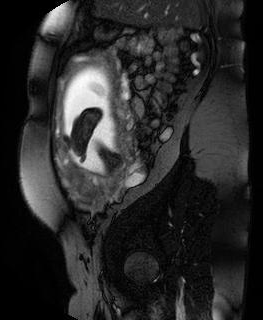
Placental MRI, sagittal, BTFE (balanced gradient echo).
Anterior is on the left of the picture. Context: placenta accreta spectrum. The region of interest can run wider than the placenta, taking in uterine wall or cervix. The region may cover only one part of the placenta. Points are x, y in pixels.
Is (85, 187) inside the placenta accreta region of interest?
Yes, it lies within the region.
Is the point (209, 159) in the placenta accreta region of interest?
No.